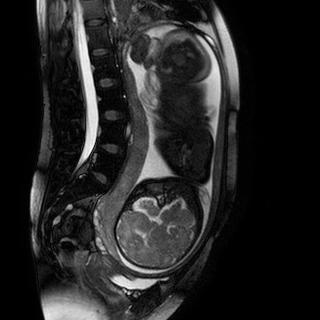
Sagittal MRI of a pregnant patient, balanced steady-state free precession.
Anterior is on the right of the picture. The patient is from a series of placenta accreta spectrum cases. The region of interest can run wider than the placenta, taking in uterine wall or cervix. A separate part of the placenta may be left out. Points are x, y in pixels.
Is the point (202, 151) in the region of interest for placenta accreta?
No, it lies outside the region.
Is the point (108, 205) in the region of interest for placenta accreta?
Yes.